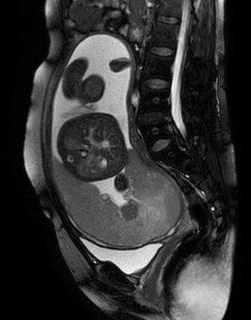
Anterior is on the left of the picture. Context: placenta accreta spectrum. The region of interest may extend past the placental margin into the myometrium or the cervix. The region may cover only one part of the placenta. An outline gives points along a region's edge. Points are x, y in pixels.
Sagittal MRI of the gravid uterus, BTFE (balanced gradient echo).
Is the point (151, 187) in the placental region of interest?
Yes, it lies within the region.
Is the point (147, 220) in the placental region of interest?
Yes, it lies within the region.
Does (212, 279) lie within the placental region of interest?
No, it is outside.
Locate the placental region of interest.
Placental region of interest: outline 129,151 143,154 175,181 196,223 192,227 174,238 146,241 127,249 99,245 74,226 53,182 51,158 74,180 93,186 103,203 121,210 133,201 125,171.